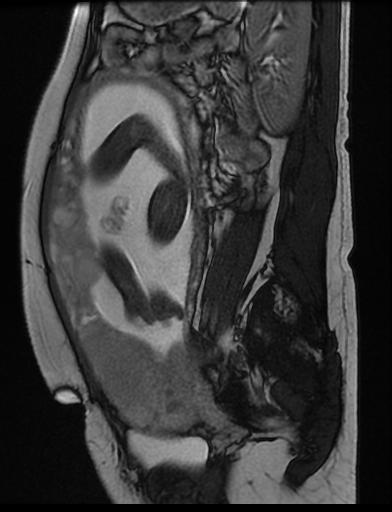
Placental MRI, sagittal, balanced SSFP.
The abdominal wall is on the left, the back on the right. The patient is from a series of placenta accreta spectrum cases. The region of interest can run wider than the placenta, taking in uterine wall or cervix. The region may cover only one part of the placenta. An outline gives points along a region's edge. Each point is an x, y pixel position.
Position of the region of interest for placenta accreta: outline 54,280 89,294 110,327 146,340 151,358 160,361 179,342 211,396 209,417 177,436 146,432 124,419 79,353.
- The region is at most about 35% as thick as it is long.